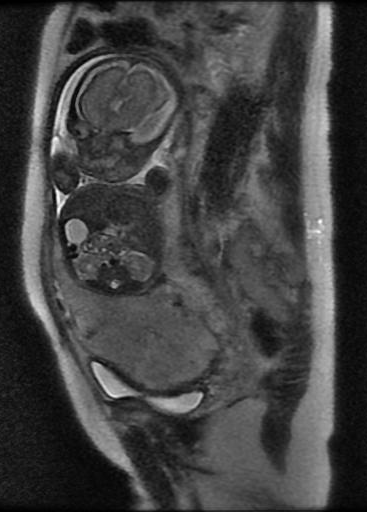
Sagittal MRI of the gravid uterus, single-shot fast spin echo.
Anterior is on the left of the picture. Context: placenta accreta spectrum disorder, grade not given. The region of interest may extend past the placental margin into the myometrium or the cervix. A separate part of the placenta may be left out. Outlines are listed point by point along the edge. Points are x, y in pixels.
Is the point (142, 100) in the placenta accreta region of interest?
No, it lies outside the region.
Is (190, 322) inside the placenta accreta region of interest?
Yes, it lies within the region.
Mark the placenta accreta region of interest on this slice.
Placenta accreta region of interest: outline (184, 143) (194, 233) (206, 270) (231, 310) (231, 325) (201, 387) (158, 396) (92, 356) (77, 338) (50, 269) (51, 230) (77, 289) (110, 299) (157, 296) (168, 278) (163, 203) (174, 185) (170, 160).